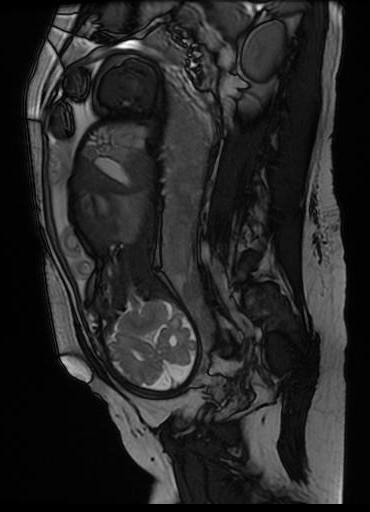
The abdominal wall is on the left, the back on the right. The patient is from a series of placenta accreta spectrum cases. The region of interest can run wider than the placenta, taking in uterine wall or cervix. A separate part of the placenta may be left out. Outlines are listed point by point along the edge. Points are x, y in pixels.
MRI of the pelvis in pregnancy, sagittal plane, BTFE (balanced gradient echo).
The placenta accreta region of interest spans about 60% of the picture's height.
Placenta accreta region of interest: outline 178,65 214,111 212,146 195,228 195,244 197,263 214,312 216,330 204,371 199,374 203,344 181,292 169,278 161,254 168,86.